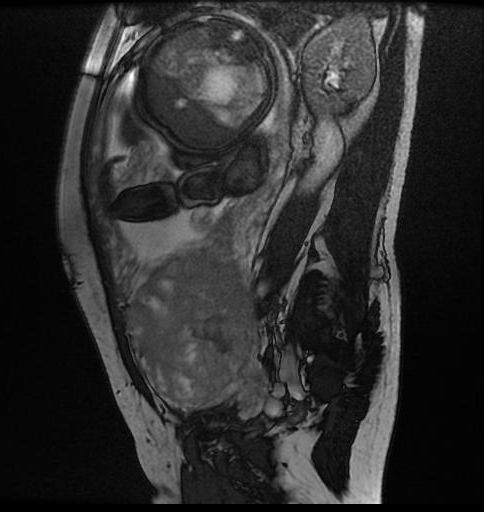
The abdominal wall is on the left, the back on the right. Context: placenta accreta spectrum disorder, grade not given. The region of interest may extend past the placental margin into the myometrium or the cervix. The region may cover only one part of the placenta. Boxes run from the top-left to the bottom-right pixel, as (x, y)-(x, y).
Sagittal MRI of the gravid uterus, balanced turbo field echo.
- The placental region of interest fills about 8% of the picture.
Position of the placental region of interest: box (120, 203)-(271, 416).